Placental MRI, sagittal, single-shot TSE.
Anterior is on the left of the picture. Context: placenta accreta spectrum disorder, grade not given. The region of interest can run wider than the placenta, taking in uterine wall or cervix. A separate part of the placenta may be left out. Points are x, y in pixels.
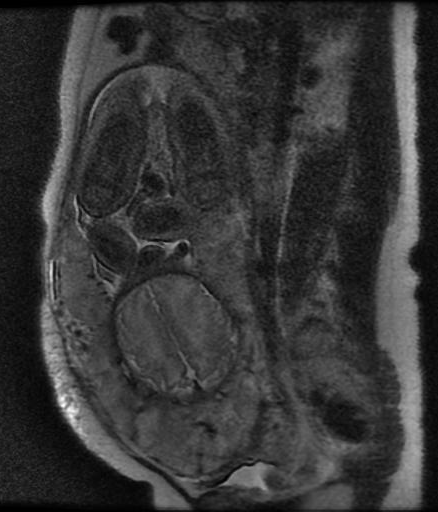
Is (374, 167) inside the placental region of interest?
No, it lies outside the region.
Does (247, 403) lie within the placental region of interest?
Yes, it lies within the region.
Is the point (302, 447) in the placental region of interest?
No.